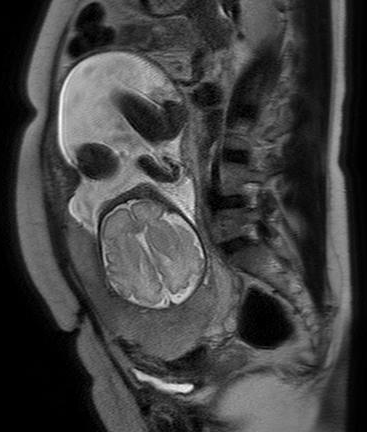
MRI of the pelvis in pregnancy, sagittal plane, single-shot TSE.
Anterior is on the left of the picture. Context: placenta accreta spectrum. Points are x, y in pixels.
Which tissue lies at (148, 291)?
Fetal brain.
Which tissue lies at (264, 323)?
Rectum or sigmoid colon.
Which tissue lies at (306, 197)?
Paraspinal muscle.
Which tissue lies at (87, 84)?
Amniotic fluid.
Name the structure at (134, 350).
Myometrium.